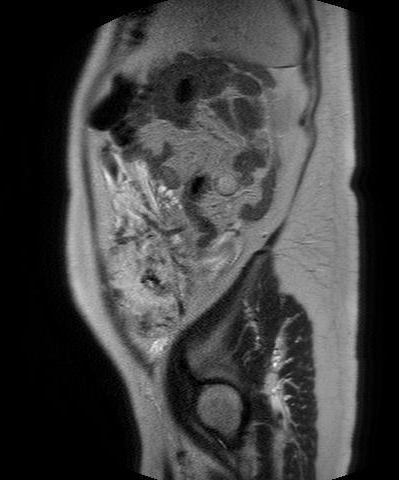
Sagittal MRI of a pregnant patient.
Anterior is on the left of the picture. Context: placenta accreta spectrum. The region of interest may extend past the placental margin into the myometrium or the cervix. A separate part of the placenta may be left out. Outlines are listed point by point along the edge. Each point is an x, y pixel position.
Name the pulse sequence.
Single-shot turbo spin echo (ssh-TSE).
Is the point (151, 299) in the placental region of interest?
Yes.
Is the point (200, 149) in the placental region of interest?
No, it lies outside the region.
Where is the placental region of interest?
Placental region of interest: outline 146,232 181,236 193,258 191,292 177,325 163,333 133,335 121,316 109,274 120,245.